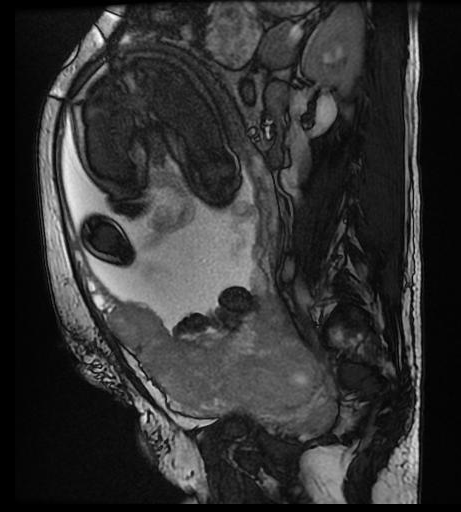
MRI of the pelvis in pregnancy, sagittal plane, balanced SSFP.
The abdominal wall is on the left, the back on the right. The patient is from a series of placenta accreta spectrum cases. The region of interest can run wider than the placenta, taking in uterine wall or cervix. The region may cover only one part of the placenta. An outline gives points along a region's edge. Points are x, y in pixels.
The placental region of interest spans about 35% of the picture's height. It fills about 8% of the picture.
Position of the placental region of interest: outline (272, 261) (284, 306) (331, 377) (335, 417) (301, 437) (260, 424) (243, 406) (204, 418) (175, 412) (107, 324) (112, 307) (129, 301) (147, 306) (177, 339) (227, 340) (258, 309) (253, 285).